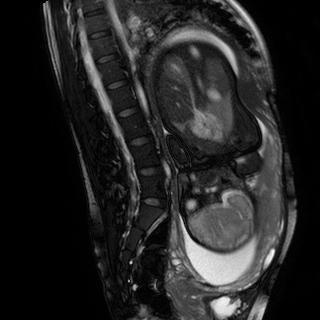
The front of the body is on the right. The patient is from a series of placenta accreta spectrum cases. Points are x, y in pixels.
Sagittal MRI of the gravid uterus, balanced turbo field echo.
{"fetal trunk": "(198, 68) and (168, 98)", "maternal vertebral body": "(153, 186)", "placenta": "(265, 207)", "fetal brain": "(202, 225)", "maternal bladder": "(222, 303)"}